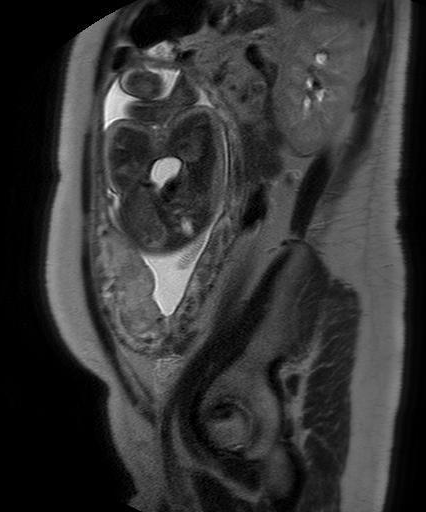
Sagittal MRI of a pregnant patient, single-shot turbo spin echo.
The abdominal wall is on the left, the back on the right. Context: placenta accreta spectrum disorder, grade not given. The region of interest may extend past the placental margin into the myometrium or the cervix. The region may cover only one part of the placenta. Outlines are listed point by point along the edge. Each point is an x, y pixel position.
The placenta accreta region of interest fills about 4% of the picture.
Placenta accreta region of interest: outline 227,212 234,219 234,237 214,273 193,334 168,354 141,353 121,341 100,304 92,228 103,221 136,244 154,272 152,303 169,316 191,289 211,237.